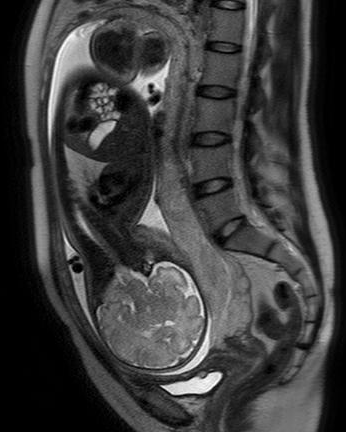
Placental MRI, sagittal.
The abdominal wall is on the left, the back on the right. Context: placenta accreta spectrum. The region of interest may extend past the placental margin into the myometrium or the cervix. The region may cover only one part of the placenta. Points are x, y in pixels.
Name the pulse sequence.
Single-shot fast spin echo.
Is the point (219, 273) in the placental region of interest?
Yes.
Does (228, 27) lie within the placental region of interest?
No.
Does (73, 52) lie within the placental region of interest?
No, it is outside.